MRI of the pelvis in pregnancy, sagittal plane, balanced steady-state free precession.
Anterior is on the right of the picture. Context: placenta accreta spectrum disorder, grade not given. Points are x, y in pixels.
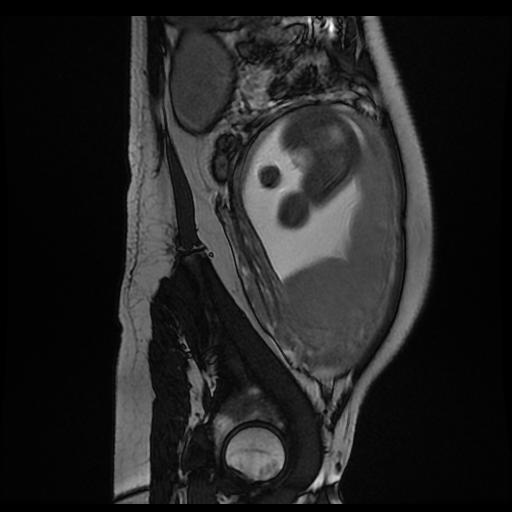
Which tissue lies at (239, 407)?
Hip bone.
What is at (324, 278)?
Placenta.
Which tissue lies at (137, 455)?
Subcutaneous fat.
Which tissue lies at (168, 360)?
Gluteal muscle.